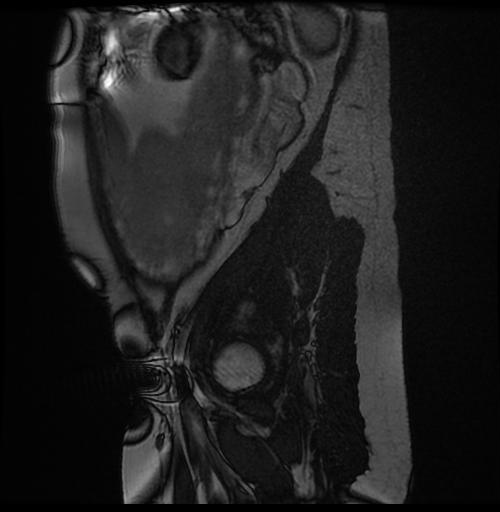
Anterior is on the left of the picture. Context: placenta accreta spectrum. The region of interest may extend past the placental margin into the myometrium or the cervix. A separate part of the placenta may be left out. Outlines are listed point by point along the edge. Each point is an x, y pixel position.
Placental MRI, sagittal, BTFE (balanced gradient echo).
{"placental region of interest": "outline 225,24 242,39 249,111 230,138 220,223 209,246 180,279 162,282 136,262 106,202 97,133 106,104 121,116 128,157 138,153 150,129 177,135 200,76 212,68"}
The region is at most about 40% as thick as it is long.